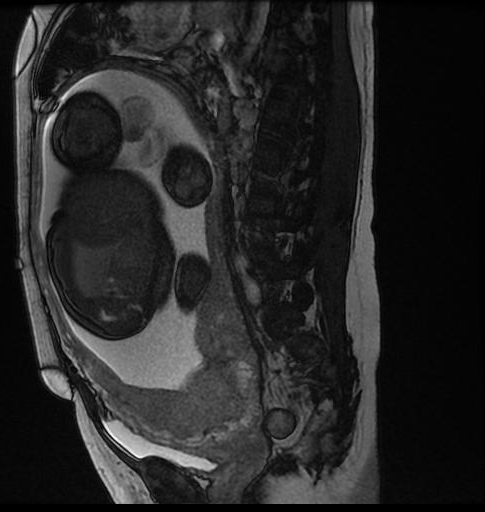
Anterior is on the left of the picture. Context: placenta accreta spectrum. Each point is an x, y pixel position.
Sagittal MRI of the gravid uterus, balanced turbo field echo.
{"maternal vertebral body": "(299, 56) and (285, 137)", "paraspinal muscle": "(336, 109) and (326, 206)", "fetal trunk": "(109, 195), (160, 259) and (98, 271)"}